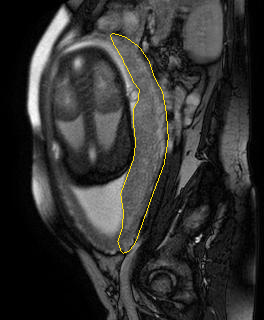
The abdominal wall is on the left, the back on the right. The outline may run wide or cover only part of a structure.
Sagittal MRI of a pregnant patient, BTFE (balanced gradient echo), with an outline drawn in.
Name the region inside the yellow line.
The placental region of interest. From top to bottom the region covers roughly 70% of the picture.